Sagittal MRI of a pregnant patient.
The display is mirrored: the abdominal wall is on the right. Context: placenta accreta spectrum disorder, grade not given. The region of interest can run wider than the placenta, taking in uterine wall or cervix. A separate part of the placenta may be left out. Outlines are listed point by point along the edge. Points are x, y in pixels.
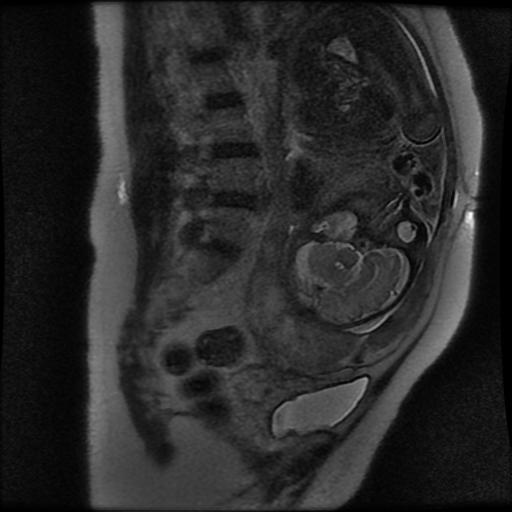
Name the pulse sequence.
Single-shot turbo spin echo (ssh-TSE).
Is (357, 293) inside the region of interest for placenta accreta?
No, it is outside.
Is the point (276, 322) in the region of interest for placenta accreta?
Yes, it is inside.
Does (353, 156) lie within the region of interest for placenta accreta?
No, it lies outside the region.
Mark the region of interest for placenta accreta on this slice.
Region of interest for placenta accreta: outline 286,201 270,214 249,282 246,310 270,360 283,373 317,374 386,355 413,326 433,281 440,234 430,245 402,306 370,329 341,333 311,324 281,287 279,259 290,233.